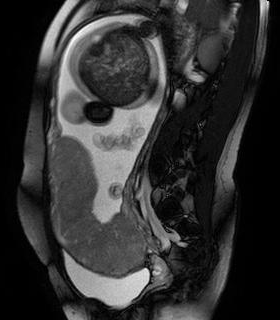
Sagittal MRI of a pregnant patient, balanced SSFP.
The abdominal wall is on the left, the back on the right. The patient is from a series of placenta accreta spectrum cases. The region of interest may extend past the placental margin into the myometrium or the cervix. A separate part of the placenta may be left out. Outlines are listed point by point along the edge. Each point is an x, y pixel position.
From top to bottom the placental region of interest covers roughly 45% of the picture.
Position of the placental region of interest: outline (61, 136) (79, 143) (90, 157) (95, 180) (90, 212) (96, 219) (101, 224) (109, 223) (122, 212) (125, 201) (143, 218) (153, 243) (145, 266) (120, 277) (103, 274) (76, 261) (56, 236) (47, 149) (52, 139).